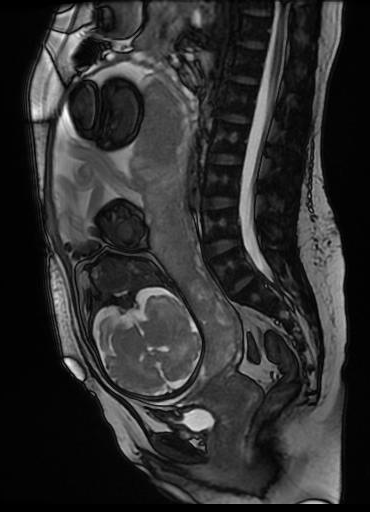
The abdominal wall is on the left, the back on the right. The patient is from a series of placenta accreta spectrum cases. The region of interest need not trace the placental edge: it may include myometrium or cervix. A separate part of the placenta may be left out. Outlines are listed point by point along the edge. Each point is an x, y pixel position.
Placental MRI, sagittal, balanced turbo field echo.
Placental region of interest: outline 156,71 168,71 197,99 186,194 211,279 235,304 243,324 243,352 237,370 260,389 259,403 248,416 229,422 210,410 178,402 202,380 206,347 202,325 153,246 134,175 133,150 143,125 151,75.
- The region fills about 9% of the picture.
- At its thickest the region measures about 15% of its long extent.